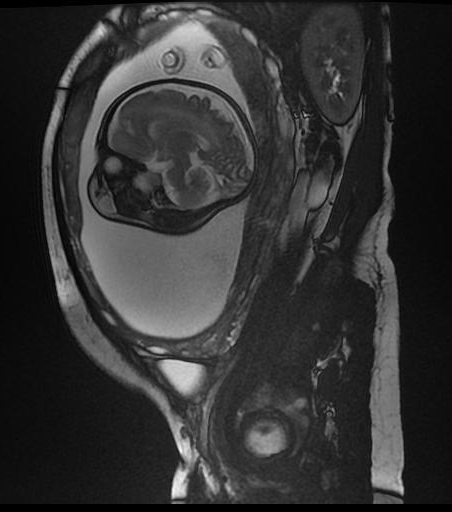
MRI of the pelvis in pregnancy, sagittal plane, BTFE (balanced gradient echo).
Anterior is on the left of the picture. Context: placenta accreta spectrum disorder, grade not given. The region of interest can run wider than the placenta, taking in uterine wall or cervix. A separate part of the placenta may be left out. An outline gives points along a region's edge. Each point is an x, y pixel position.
The region of interest for placenta accreta fills about 6% of the picture. At its thickest the region measures about 15% of its long extent.
Position of the region of interest for placenta accreta: outline (200, 8) (217, 11) (251, 30) (279, 57) (295, 130) (296, 163) (283, 222) (242, 327) (223, 353) (193, 357) (153, 352) (136, 345) (134, 336) (184, 339) (198, 336) (218, 322) (236, 279) (261, 162) (261, 137) (249, 101) (234, 74) (229, 51) (203, 21).